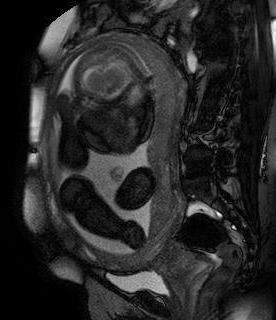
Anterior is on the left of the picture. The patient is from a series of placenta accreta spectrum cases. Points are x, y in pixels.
MRI of the pelvis in pregnancy, sagittal plane, balanced turbo field echo.
Position of the fetal trunk: (110, 127).
Position of the fetal limb: (73, 147) and (92, 213).
Position of the rectum or sigmoid colon: (200, 231).
Position of the cervix: (168, 256).